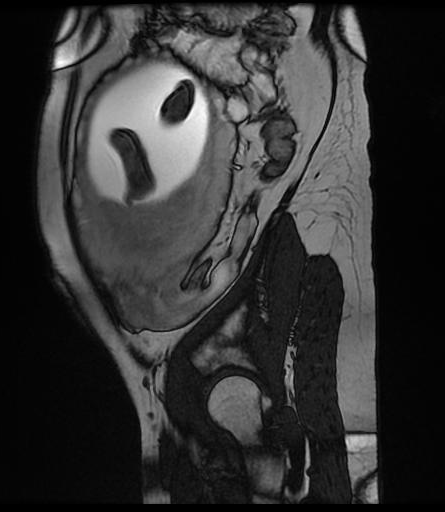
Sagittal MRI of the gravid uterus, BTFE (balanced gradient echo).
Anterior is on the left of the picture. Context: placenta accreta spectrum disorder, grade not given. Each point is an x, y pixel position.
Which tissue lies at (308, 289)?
Gluteal muscle.
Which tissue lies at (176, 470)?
Hip or thigh muscle.
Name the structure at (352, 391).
Subcutaneous fat.
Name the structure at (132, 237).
Placenta.
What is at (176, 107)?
Fetal limb.